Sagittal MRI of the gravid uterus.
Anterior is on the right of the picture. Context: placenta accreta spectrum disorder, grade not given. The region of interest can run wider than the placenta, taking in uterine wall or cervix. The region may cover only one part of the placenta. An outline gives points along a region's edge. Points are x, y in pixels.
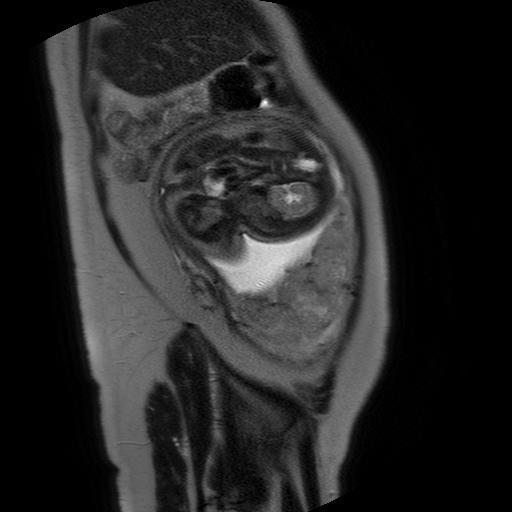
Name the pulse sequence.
Single-shot turbo spin echo (ssh-TSE).
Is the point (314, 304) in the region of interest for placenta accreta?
Yes, it is inside.
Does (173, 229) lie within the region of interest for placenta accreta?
No.
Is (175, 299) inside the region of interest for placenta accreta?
No, it lies outside the region.
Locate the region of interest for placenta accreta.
Region of interest for placenta accreta: outline (343, 194) (309, 263) (290, 267) (283, 277) (283, 300) (246, 299) (220, 280) (229, 319) (262, 351) (295, 363) (318, 356) (340, 324) (356, 279) (356, 219).